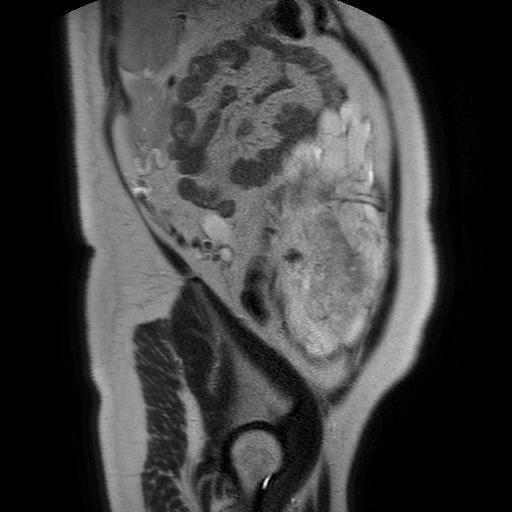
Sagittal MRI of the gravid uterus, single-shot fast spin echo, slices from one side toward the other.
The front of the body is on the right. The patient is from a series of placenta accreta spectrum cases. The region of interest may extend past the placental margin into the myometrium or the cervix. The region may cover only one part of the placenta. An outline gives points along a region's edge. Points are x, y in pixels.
Image 1: region of interest for placenta accreta, outline (296, 184) (276, 187) (270, 214) (273, 289) (298, 343) (309, 353) (327, 353) (356, 339) (371, 281) (326, 199).
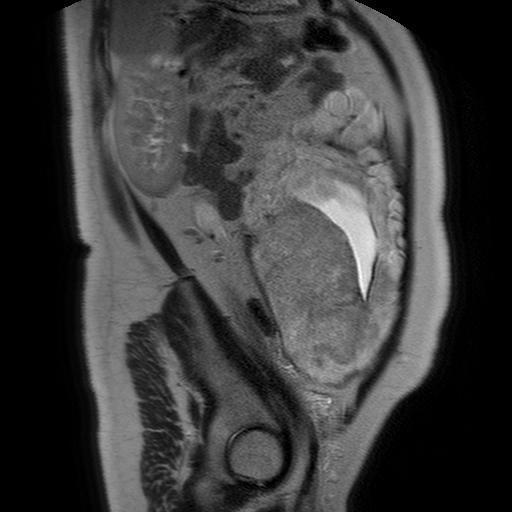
Image 2: region of interest, outline (272, 193) (247, 198) (244, 242) (289, 361) (311, 384) (343, 386) (383, 346) (397, 294) (394, 253) (379, 241) (366, 299) (349, 244) (334, 224) (320, 210).
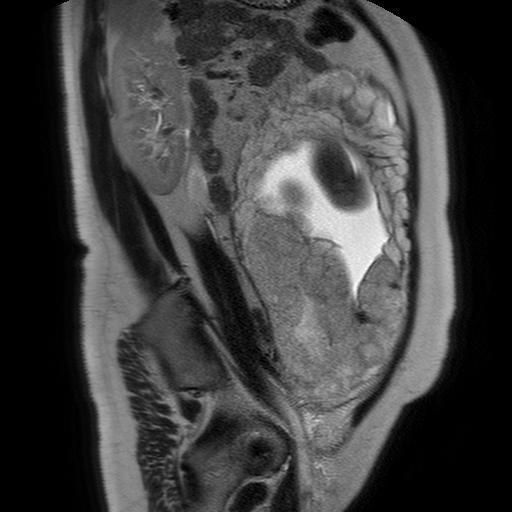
Image 3: region of interest, outline (248, 198) (234, 203) (232, 233) (297, 400) (320, 408) (366, 392) (391, 365) (406, 311) (403, 233) (368, 268) (359, 309) (352, 305) (339, 249) (304, 238) (295, 220) (254, 210).
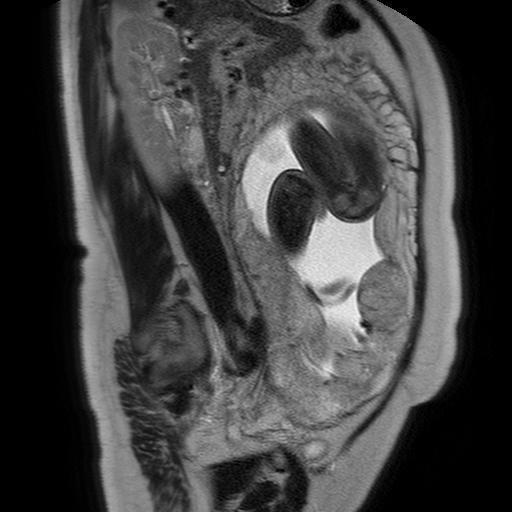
Image 4: region of interest, outline (235, 176) (233, 246) (261, 309) (270, 380) (286, 412) (306, 422) (345, 416) (394, 371) (410, 332) (416, 268) (394, 243) (374, 263) (362, 280) (369, 333) (320, 371) (314, 362) (326, 341) (323, 316) (253, 225).
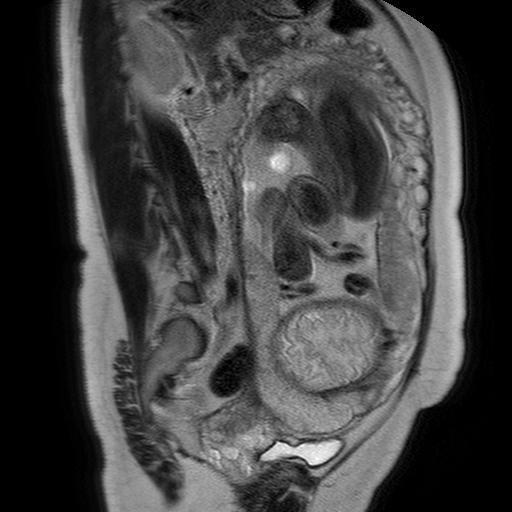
Image 5: region of interest, outline (394, 170) (379, 228) (379, 266) (393, 338) (388, 360) (373, 382) (319, 397) (298, 391) (276, 369) (272, 339) (275, 280) (267, 256) (240, 241) (249, 272) (257, 382) (252, 392) (220, 411) (239, 442) (262, 447) (281, 433) (311, 440) (344, 429) (385, 397) (412, 361) (427, 277) (424, 234).
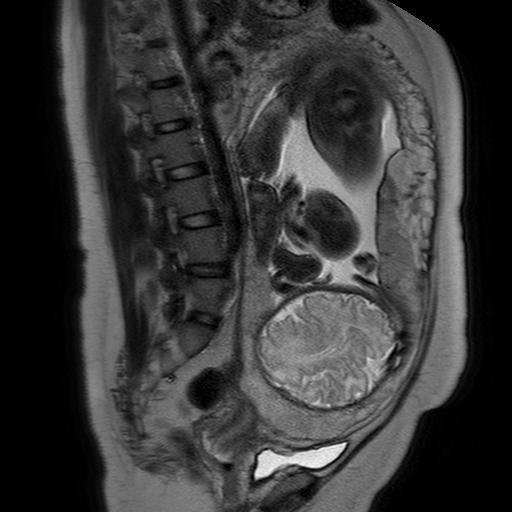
Image 6: region of interest, outline (402, 153) (385, 170) (379, 201) (379, 263) (412, 318) (400, 368) (369, 399) (327, 415) (289, 402) (258, 372) (255, 332) (269, 305) (271, 278) (258, 266) (245, 238) (237, 313) (242, 353) (238, 381) (220, 409) (201, 424) (212, 457) (229, 461) (249, 441) (317, 445) (376, 418) (390, 401) (419, 348) (430, 283) (434, 214) (434, 172).
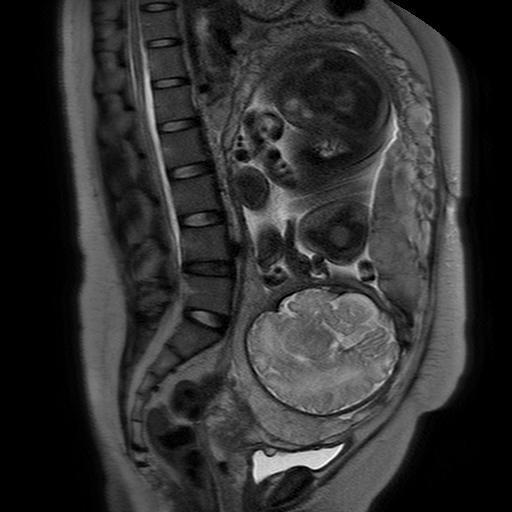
Image 7: region of interest, outline (394, 148) (377, 188) (372, 238) (382, 281) (391, 298) (403, 306) (410, 322) (408, 341) (388, 389) (374, 403) (354, 415) (322, 420) (294, 416) (273, 403) (249, 370) (243, 345) (261, 294) (249, 249) (227, 377) (208, 407) (210, 441) (241, 449) (252, 444) (309, 447) (336, 439) (375, 413) (400, 383) (420, 327) (428, 275) (409, 177).
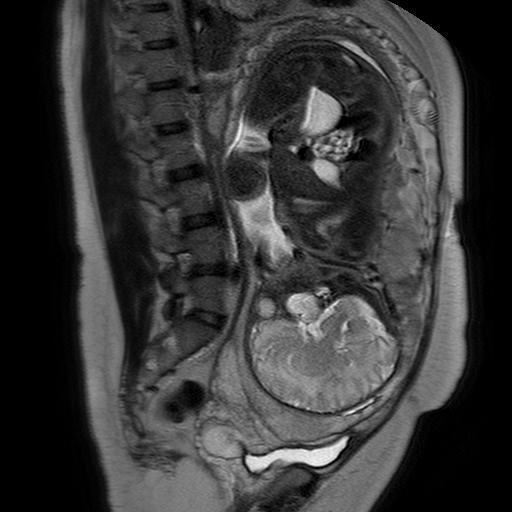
Image 8: region of interest, outline (393, 166) (395, 216) (376, 258) (377, 270) (397, 300) (404, 343) (402, 366) (378, 396) (365, 409) (355, 413) (301, 417) (270, 400) (256, 387) (246, 367) (241, 344) (244, 311) (252, 284) (250, 262) (244, 253) (246, 275) (219, 356) (213, 387) (221, 407) (238, 425) (239, 432) (253, 444) (269, 447) (328, 442) (341, 429) (372, 414) (406, 371) (427, 314) (429, 232).
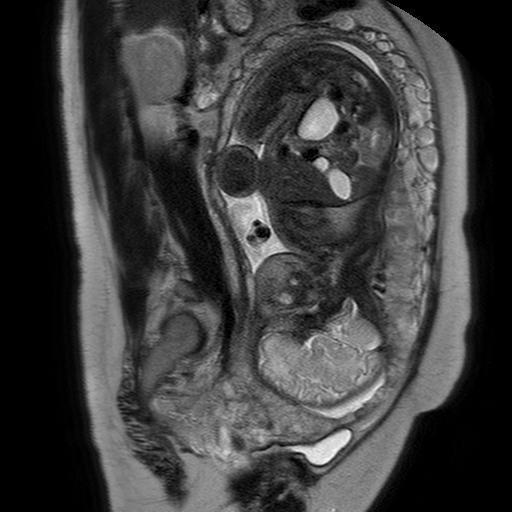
Image 9: region of interest, outline (399, 158) (391, 208) (391, 239) (395, 254) (391, 293) (391, 364) (385, 380) (366, 406) (340, 416) (321, 415) (297, 408) (261, 384) (250, 365) (250, 277) (239, 257) (247, 302) (237, 335) (232, 380) (244, 409) (268, 430) (295, 440) (325, 437) (373, 404) (394, 380) (409, 351) (422, 320) (427, 278) (409, 182).
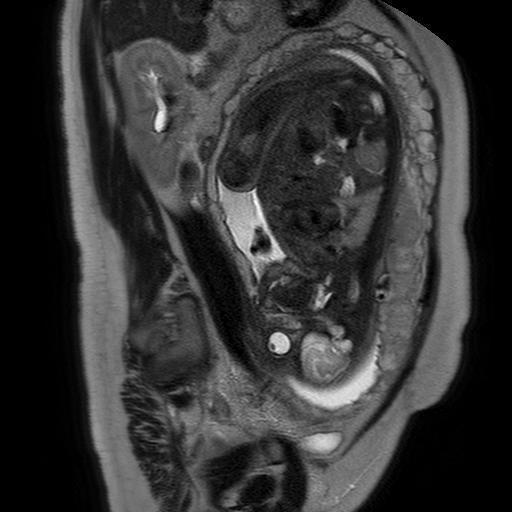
Image 10: region of interest, outline (405, 151) (404, 181) (394, 225) (378, 377) (351, 406) (330, 410) (296, 395) (280, 382) (267, 383) (288, 411) (312, 419) (340, 418) (374, 401) (399, 370) (418, 329) (429, 280) (430, 219) (425, 185).
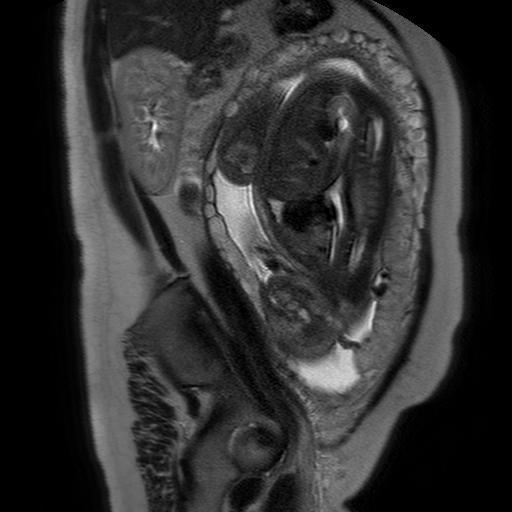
Image 11: region of interest, outline (402, 195) (385, 244) (391, 279) (374, 331) (356, 356) (361, 374) (391, 357) (412, 318) (424, 230) (416, 209).
The region is largest on image 3.